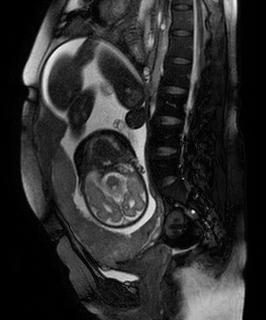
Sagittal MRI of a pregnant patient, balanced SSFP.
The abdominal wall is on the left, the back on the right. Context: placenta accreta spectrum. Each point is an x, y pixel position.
Maternal vertebral body: (160, 135) and (160, 166).
Rectum or sigmoid colon: (191, 232).
Placenta: (100, 245).
Cervix: (149, 269).
Subcutaneous fat: (226, 299).